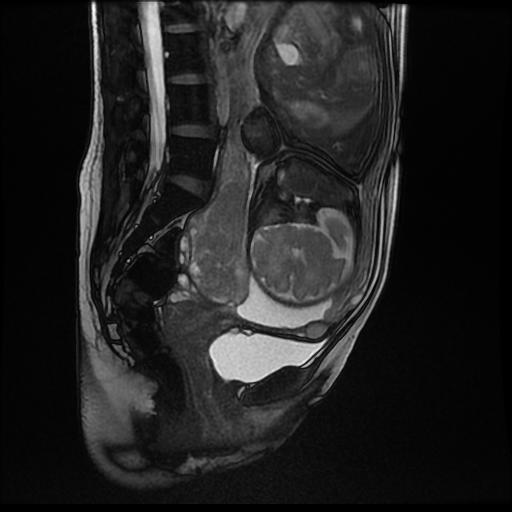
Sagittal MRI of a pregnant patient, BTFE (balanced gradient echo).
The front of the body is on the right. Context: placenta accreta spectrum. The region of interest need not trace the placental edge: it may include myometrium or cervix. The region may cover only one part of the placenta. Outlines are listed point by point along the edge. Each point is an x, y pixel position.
Placenta accreta region of interest: outline 235,57 228,57 230,103 216,186 207,205 185,224 191,248 189,274 199,299 171,302 164,306 161,318 166,342 183,356 233,322 235,310 247,293 244,231 249,170 240,153 238,130 252,90 245,65.
Measurements: From top to bottom the region covers roughly 60% of the picture. It fills about 5% of the picture.